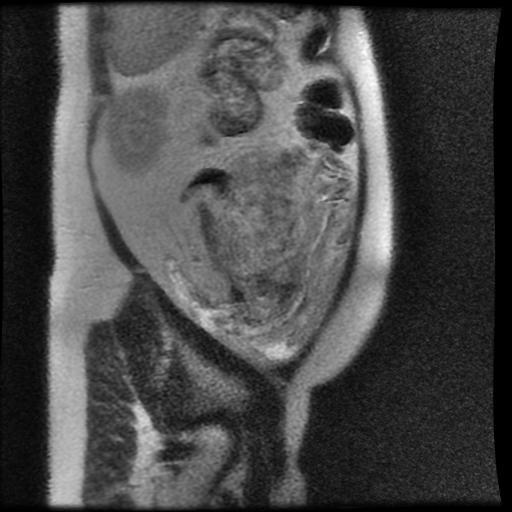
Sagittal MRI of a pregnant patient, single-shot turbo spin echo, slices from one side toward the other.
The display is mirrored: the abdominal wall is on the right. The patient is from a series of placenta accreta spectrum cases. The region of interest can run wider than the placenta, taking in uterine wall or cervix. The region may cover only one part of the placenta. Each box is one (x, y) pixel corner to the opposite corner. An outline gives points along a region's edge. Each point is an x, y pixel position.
Image 1: placental region of interest, box (206, 160) to (332, 329).
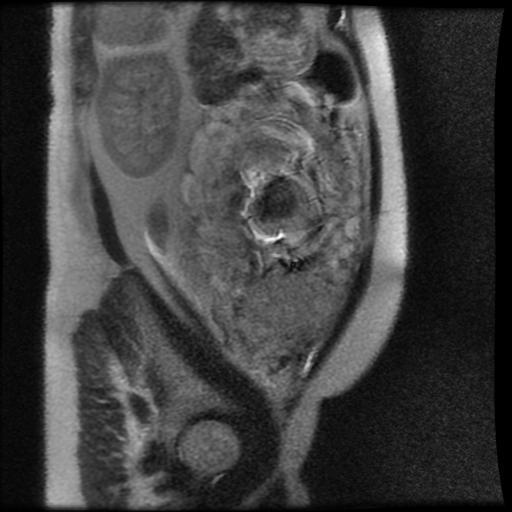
Image 2: region of interest, outline 214,176 191,176 184,201 208,295 234,356 266,375 315,346 343,291 339,271 287,277 278,269 255,282 238,225 245,192 236,177.
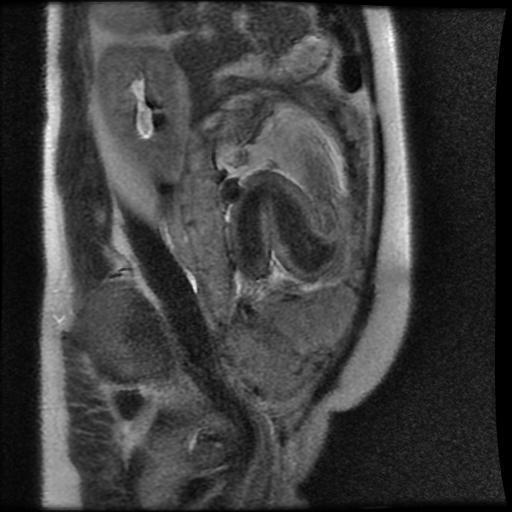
Image 3: region of interest, outline 212,127 194,129 190,163 163,222 196,277 232,379 265,409 297,393 318,369 335,348 359,299 341,283 304,297 272,290 260,312 238,325.
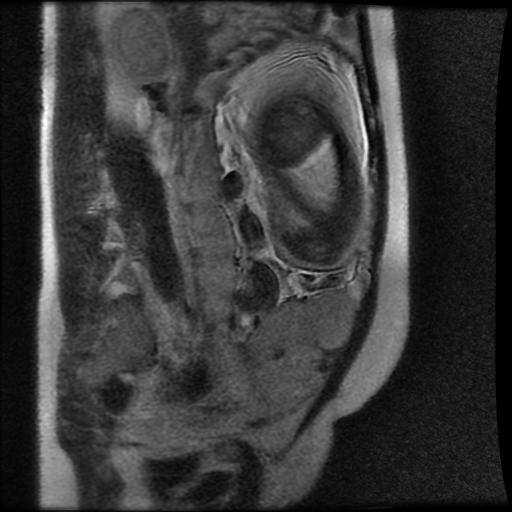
Image 4: region of interest, outline 208,119 186,148 176,178 193,261 194,309 223,404 239,426 252,426 311,395 331,376 358,304 348,287 290,300 235,345 229,329 234,243.
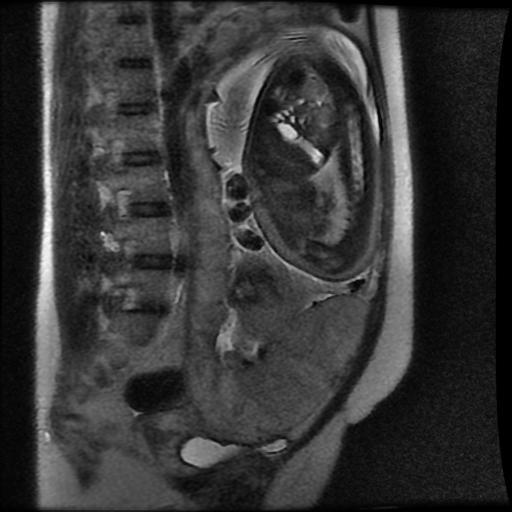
Image 5: region of interest, outline 219,67 177,107 187,211 185,381 200,432 256,444 327,399 352,352 364,307 349,294 322,302 264,343 258,361 222,364 214,337 226,311 221,296 228,234 203,115.
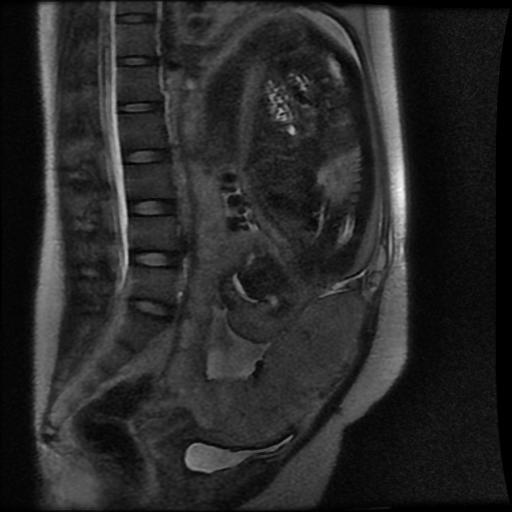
Image 6: region of interest, outline 188,74 181,95 182,144 194,194 187,303 174,347 134,419 147,450 157,455 193,442 236,450 275,443 339,387 366,320 364,302 352,294 328,294 268,347 251,379 204,378 214,284 246,240 220,228 221,203 199,159 197,87.
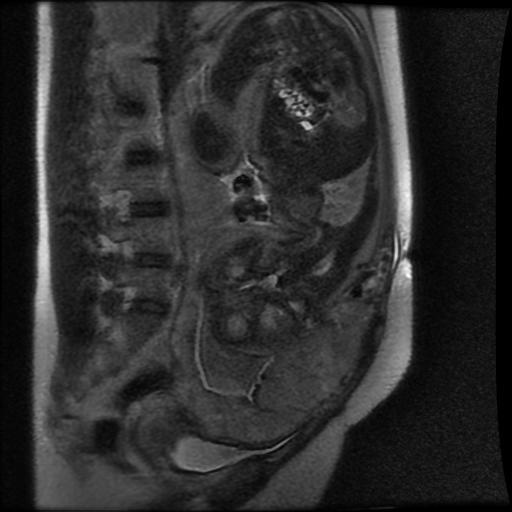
Image 7: region of interest, outline 184,113 172,114 167,126 181,182 185,245 184,288 174,317 175,374 129,432 135,449 152,452 188,431 263,449 315,413 354,368 370,327 366,300 338,304 278,351 251,397 205,387 195,341 202,260 228,204 223,188 197,170.
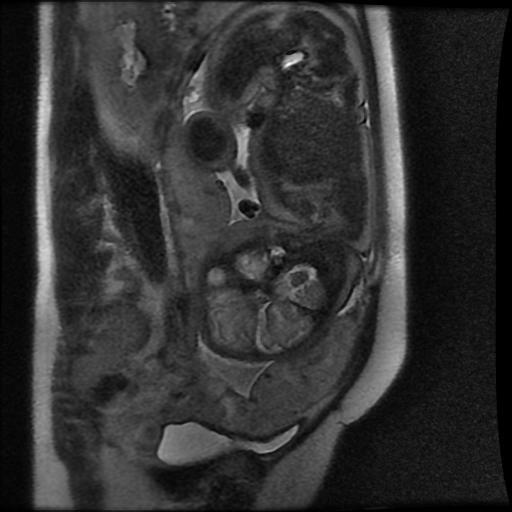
Image 8: region of interest, outline 176,125 165,155 167,203 177,253 170,404 178,415 193,417 224,434 266,438 299,422 322,404 346,369 360,317 355,310 338,319 311,354 271,365 257,379 252,399 241,397 209,371 197,348 195,279 221,231 227,195 216,178 191,159.
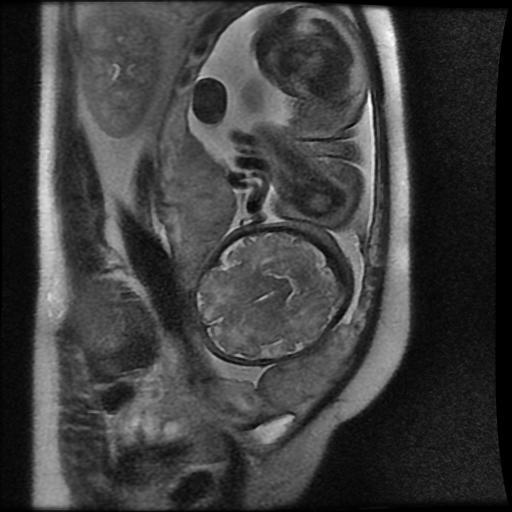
Image 9: region of interest, outline 181,128 161,147 155,206 165,220 187,329 201,358 202,390 230,426 250,427 327,388 359,336 344,324 324,346 267,370 255,388 210,375 191,303 193,284 232,219 235,198 206,150.
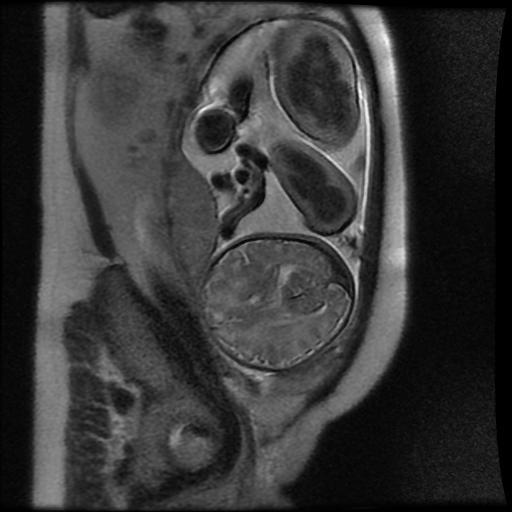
Image 10: region of interest, outline 189,161 177,168 171,204 175,257 210,357 226,379 261,398 307,389 318,382 334,363 343,342 258,385 246,373 229,365 212,342 199,307 196,281 214,243 214,211 206,183.